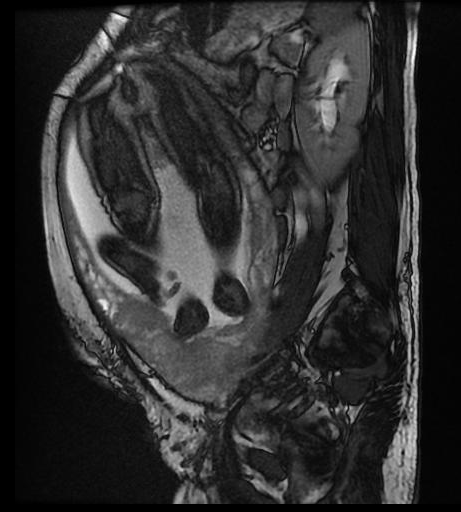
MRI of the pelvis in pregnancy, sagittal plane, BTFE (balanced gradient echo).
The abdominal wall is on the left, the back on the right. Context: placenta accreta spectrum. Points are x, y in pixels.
{"fetal limb": "(222, 222) and (192, 317)", "placenta": "(133, 306) and (216, 362)", "gluteal muscle": "(364, 476)"}